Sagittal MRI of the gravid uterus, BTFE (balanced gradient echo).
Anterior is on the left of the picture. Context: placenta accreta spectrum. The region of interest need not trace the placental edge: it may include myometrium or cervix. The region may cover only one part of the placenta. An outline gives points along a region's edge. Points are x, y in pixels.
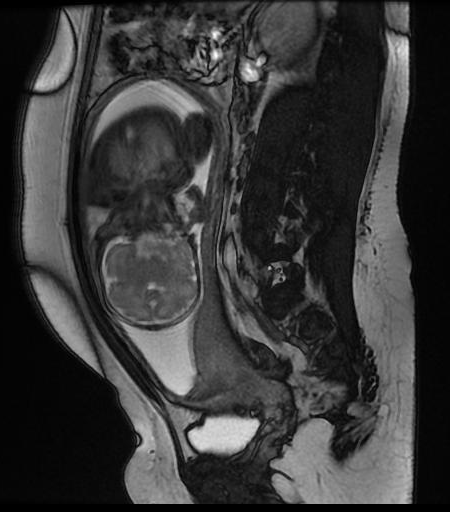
{"placenta accreta region of interest": "outline 205,227 214,241 215,272 228,323 259,375 206,398 185,398 197,390 198,382 198,321 207,297 201,239"}
From top to bottom the region covers roughly 35% of the picture.